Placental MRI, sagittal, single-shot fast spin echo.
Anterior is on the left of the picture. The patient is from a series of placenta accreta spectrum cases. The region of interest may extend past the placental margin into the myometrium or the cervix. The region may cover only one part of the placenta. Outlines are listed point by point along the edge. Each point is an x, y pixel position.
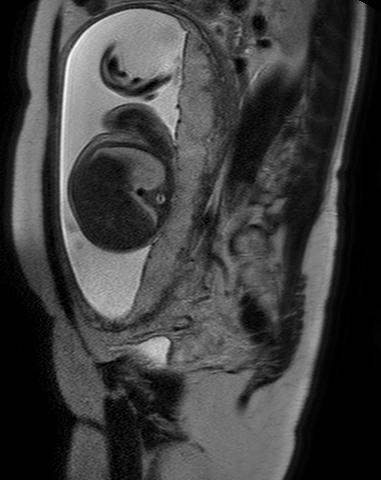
The region of interest for placenta accreta spans about 65% of the picture's height.
Position of the region of interest for placenta accreta: outline 194,20 218,43 233,76 231,126 184,274 154,315 122,324 174,203 179,104 188,26.